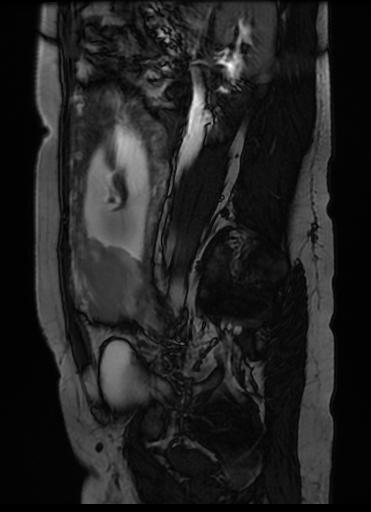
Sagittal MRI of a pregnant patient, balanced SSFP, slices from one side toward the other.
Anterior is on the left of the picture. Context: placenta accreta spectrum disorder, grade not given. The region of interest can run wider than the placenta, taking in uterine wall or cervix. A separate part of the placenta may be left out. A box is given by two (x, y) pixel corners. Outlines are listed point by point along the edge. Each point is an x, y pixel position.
Image 1: region of interest for placenta accreta, box (77, 237)-(150, 334).
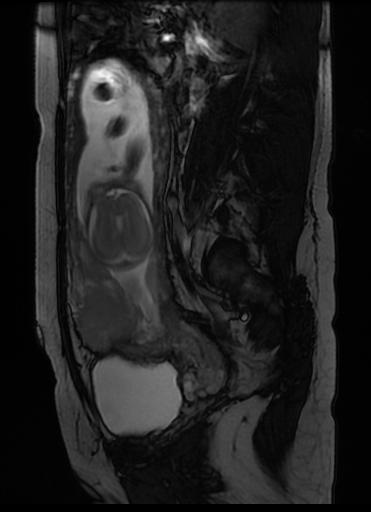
Image 2: region of interest, outline (162, 198) (168, 262) (182, 311) (226, 351) (227, 382) (208, 397) (183, 396) (180, 380) (165, 359) (148, 367) (129, 364) (117, 354) (98, 356) (86, 346) (74, 324) (69, 298) (74, 218) (93, 254) (125, 289) (139, 332) (149, 339) (160, 328) (162, 318) (149, 292) (148, 268) (157, 248) (154, 202).
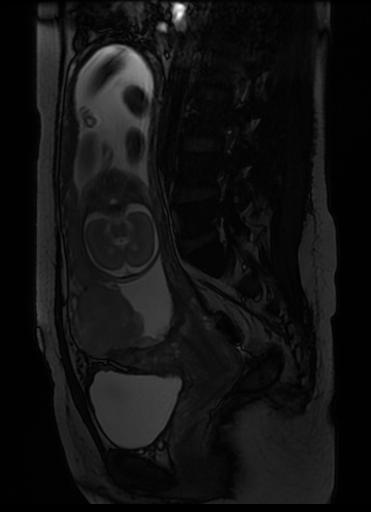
Image 3: region of interest, outline (155, 168) (180, 272) (202, 296) (221, 327) (237, 365) (226, 384) (196, 384) (184, 381) (176, 373) (159, 376) (154, 372) (129, 372) (114, 362) (88, 356) (79, 348) (67, 324) (69, 296) (59, 227) (63, 198) (72, 182) (77, 195) (79, 238) (95, 281) (124, 294) (141, 318) (138, 334) (153, 339) (170, 331) (174, 301) (165, 268) (151, 182) (150, 170).
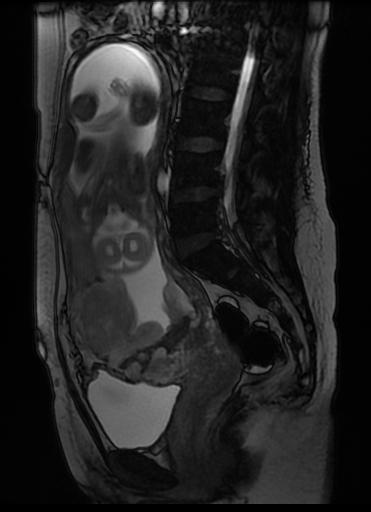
Image 4: region of interest, outline (64, 178) (88, 226) (98, 275) (123, 280) (136, 312) (134, 328) (152, 322) (165, 334) (172, 318) (161, 295) (167, 284) (160, 263) (162, 251) (169, 248) (177, 263) (206, 291) (239, 365) (236, 384) (224, 398) (174, 383) (155, 386) (143, 380) (131, 382) (97, 363) (90, 368) (93, 377) (82, 395) (73, 353) (57, 321) (64, 311) (66, 270) (54, 197).
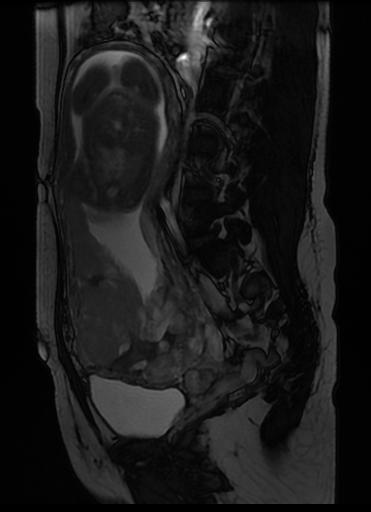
Image 5: region of interest, outline (55, 189) (66, 191) (76, 201) (92, 235) (131, 278) (146, 303) (156, 291) (160, 267) (142, 230) (143, 204) (152, 198) (163, 203) (190, 275) (220, 334) (224, 373) (207, 392) (187, 395) (170, 387) (160, 391) (132, 386) (123, 380) (86, 374) (75, 364) (73, 326) (56, 233).
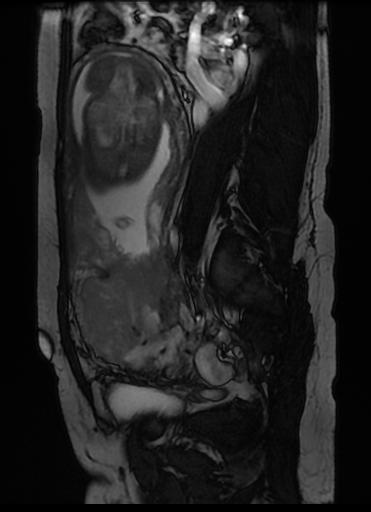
Image 6: region of interest, box (68, 192)-(197, 387).
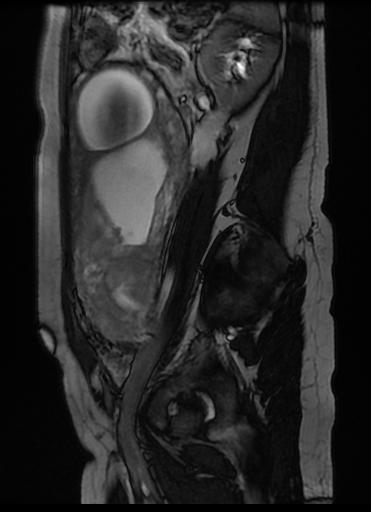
Image 7: region of interest, box (76, 171)-(173, 346).